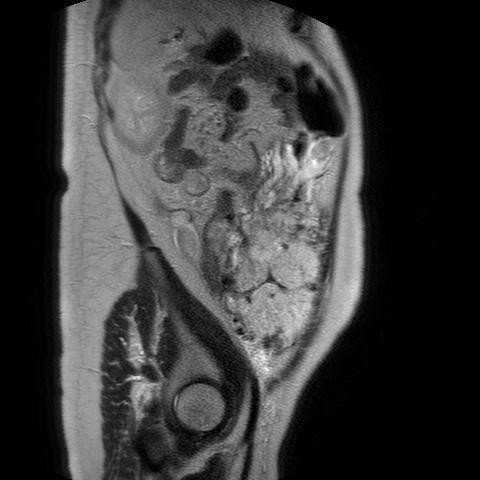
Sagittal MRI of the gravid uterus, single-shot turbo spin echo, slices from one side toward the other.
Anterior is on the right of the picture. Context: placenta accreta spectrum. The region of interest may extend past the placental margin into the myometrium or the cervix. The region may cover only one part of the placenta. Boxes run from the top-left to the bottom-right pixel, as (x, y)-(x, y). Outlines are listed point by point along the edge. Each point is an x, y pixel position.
Image 1: placental region of interest, box (226, 223)-(316, 347).
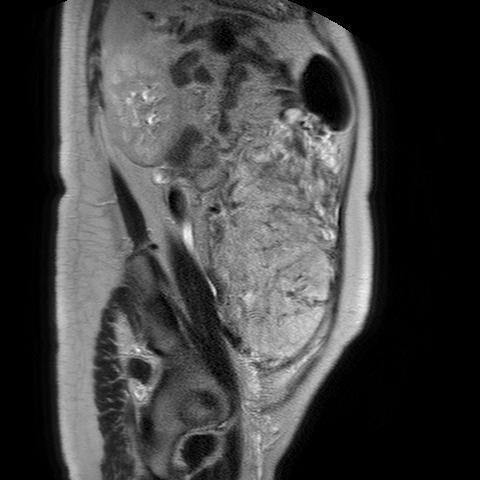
Image 2: region of interest, box (208, 175)-(330, 366).
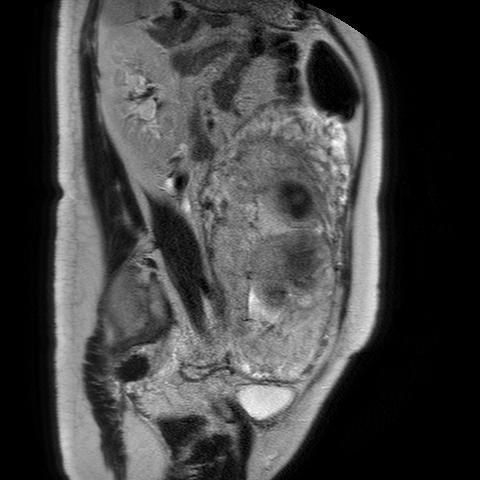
Image 3: region of interest, outline (256, 129) (224, 141) (211, 161) (201, 189) (203, 224) (225, 298) (227, 351) (235, 366) (247, 375) (290, 381) (316, 360) (331, 327) (342, 270) (339, 240) (325, 226) (318, 270) (303, 300) (287, 305) (272, 327) (253, 322) (245, 299) (260, 193) (277, 176) (308, 169) (282, 132).
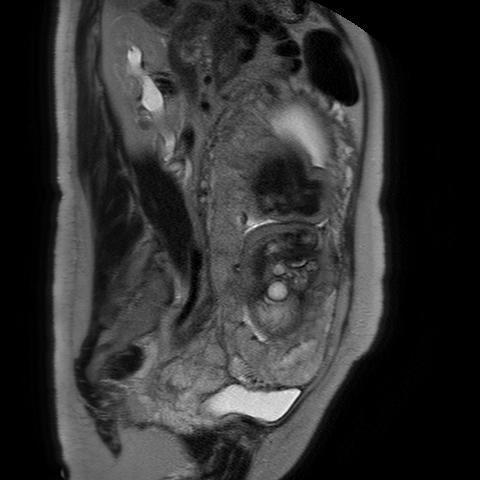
Image 4: region of interest, outline (244, 105) (233, 105) (210, 131) (200, 166) (199, 216) (211, 254) (212, 301) (204, 325) (176, 356) (177, 376) (195, 391) (216, 393) (237, 382) (251, 393) (269, 393) (315, 377) (326, 358) (338, 289) (342, 252) (339, 226) (332, 221) (325, 230) (339, 266) (332, 294) (306, 328) (283, 341) (263, 341) (245, 324) (238, 269) (245, 183) (250, 160) (270, 129) (262, 108).
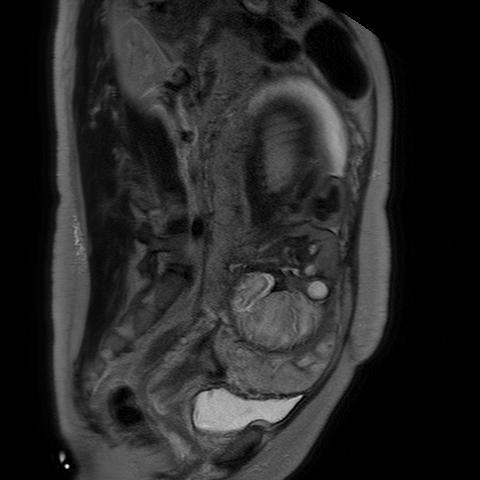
Image 5: region of interest, outline (241, 95) (214, 117) (209, 133) (204, 161) (208, 234) (200, 298) (186, 335) (151, 372) (153, 393) (164, 399) (193, 397) (205, 389) (220, 387) (254, 399) (296, 395) (318, 380) (333, 354) (343, 287) (325, 334) (291, 362) (279, 363) (246, 348) (224, 319) (222, 288) (246, 232) (239, 213) (237, 161).
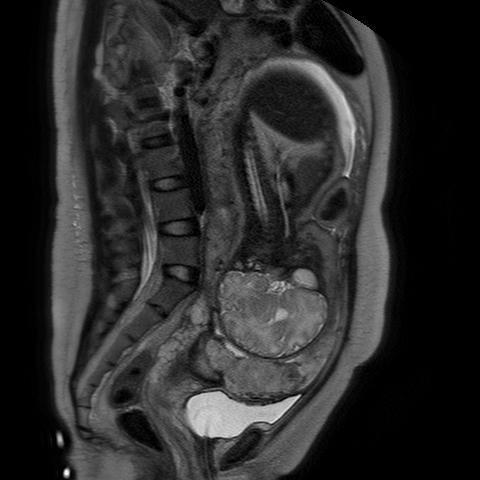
Image 6: region of interest, outline (233, 67) (216, 86) (199, 124) (209, 205) (200, 289) (153, 369) (153, 397) (181, 408) (193, 395) (213, 390) (251, 405) (292, 396) (318, 376) (341, 329) (339, 277) (333, 322) (305, 356) (282, 363) (239, 358) (212, 327) (211, 286) (235, 225) (223, 150) (224, 118) (240, 77).
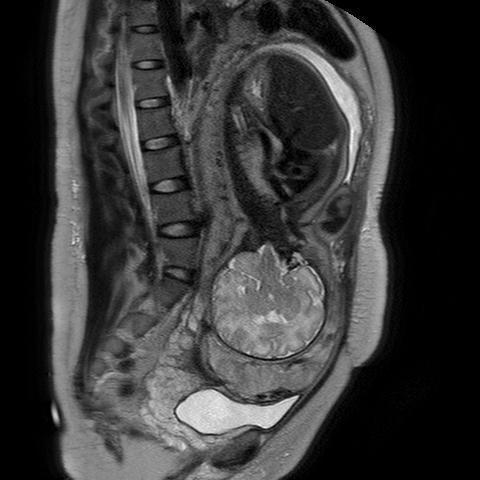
Image 7: region of interest, outline (223, 68) (199, 113) (193, 145) (201, 202) (212, 219) (192, 295) (180, 310) (162, 356) (192, 390) (217, 384) (235, 397) (270, 402) (310, 384) (319, 374) (339, 330) (342, 283) (339, 277) (326, 331) (310, 351) (295, 359) (255, 364) (220, 349) (209, 335) (204, 298) (229, 233) (216, 144) (225, 83).
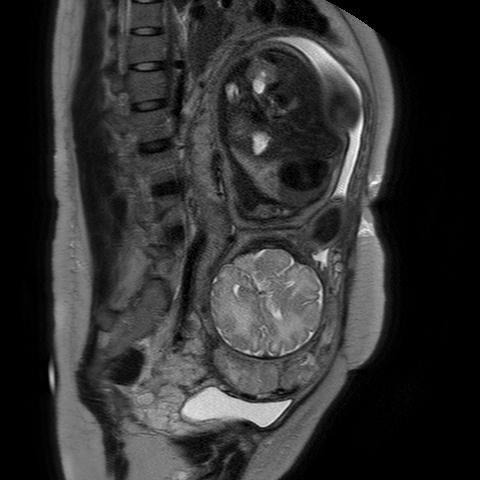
Image 8: region of interest, outline (206, 80) (186, 146) (185, 169) (191, 201) (201, 219) (206, 239) (195, 285) (195, 305) (179, 344) (161, 353) (161, 375) (173, 388) (190, 392) (216, 384) (249, 398) (276, 398) (294, 392) (309, 381) (326, 362) (338, 335) (338, 256) (336, 247) (327, 316) (320, 338) (307, 354) (298, 359) (249, 362) (233, 354) (220, 340) (207, 318) (205, 290) (215, 260) (229, 234) (229, 226) (217, 201).
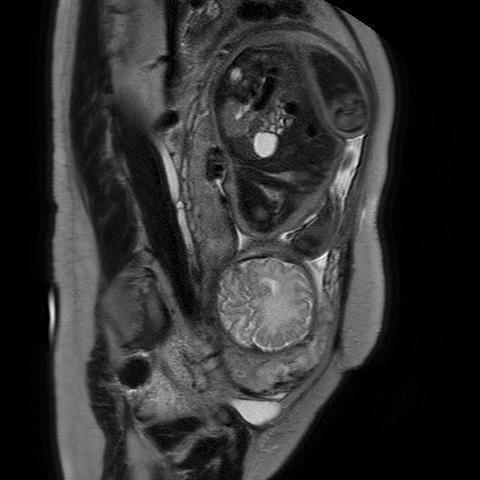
Image 9: region of interest, outline (200, 100) (192, 102) (183, 174) (184, 200) (205, 270) (202, 328) (210, 354) (221, 372) (241, 391) (256, 398) (291, 387) (319, 360) (331, 330) (332, 274) (331, 287) (316, 326) (301, 347) (283, 355) (265, 356) (246, 351) (219, 333) (211, 316) (208, 294) (215, 269) (233, 251) (233, 224) (216, 186) (203, 172) (203, 151) (209, 136) (210, 114) (208, 107).
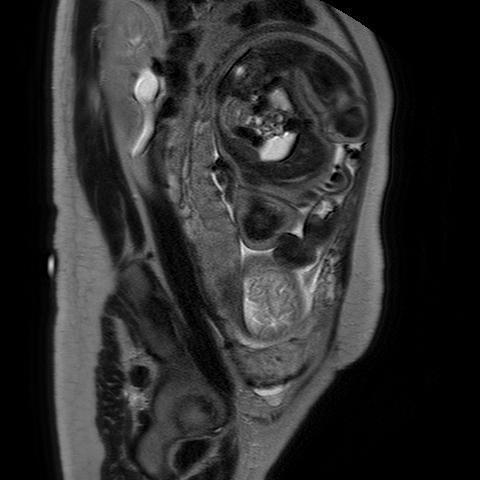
Image 10: region of interest, outline (197, 91) (182, 166) (186, 211) (225, 340) (246, 384) (261, 390) (299, 375) (320, 344) (332, 317) (330, 260) (319, 277) (313, 315) (298, 334) (272, 349) (244, 344) (230, 318) (238, 273) (235, 233) (216, 192).
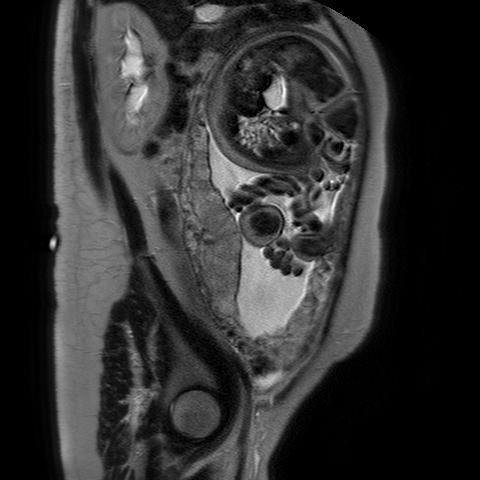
Image 11: region of interest, outline (195, 115) (183, 166) (182, 188) (185, 226) (194, 270) (216, 320) (250, 367) (262, 372) (274, 370) (299, 357) (317, 321) (332, 278) (332, 255) (318, 264) (301, 311) (292, 326) (280, 335) (251, 340) (243, 328) (236, 306) (238, 237) (231, 214) (209, 175) (205, 138).
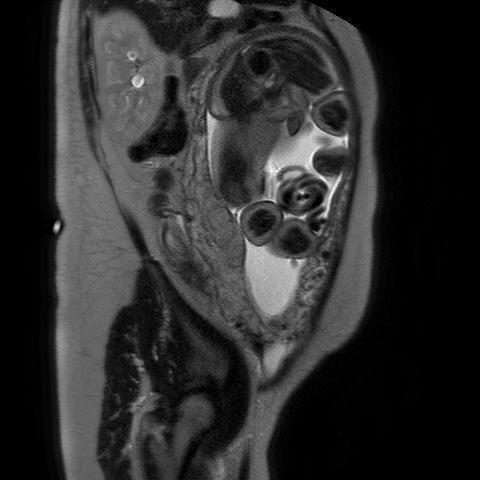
Image 12: region of interest, outline (197, 178) (185, 181) (183, 216) (191, 239) (214, 266) (224, 305) (237, 324) (265, 340) (288, 337) (303, 329) (323, 290) (330, 264) (327, 234) (307, 260) (297, 288) (282, 308) (275, 316) (261, 317) (243, 290) (243, 229) (214, 189).